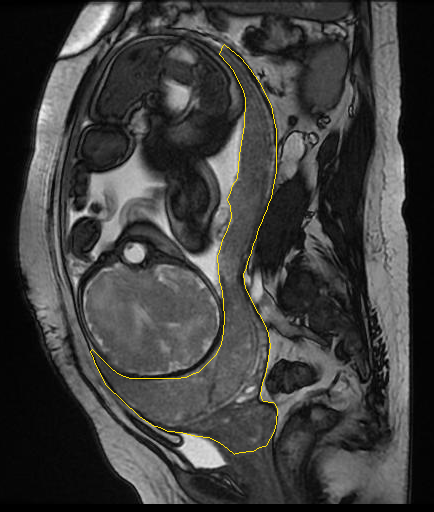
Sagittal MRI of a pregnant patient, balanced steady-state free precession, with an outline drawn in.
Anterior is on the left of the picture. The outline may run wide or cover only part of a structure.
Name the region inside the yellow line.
The placental region of interest. From top to bottom the region covers roughly 80% of the picture.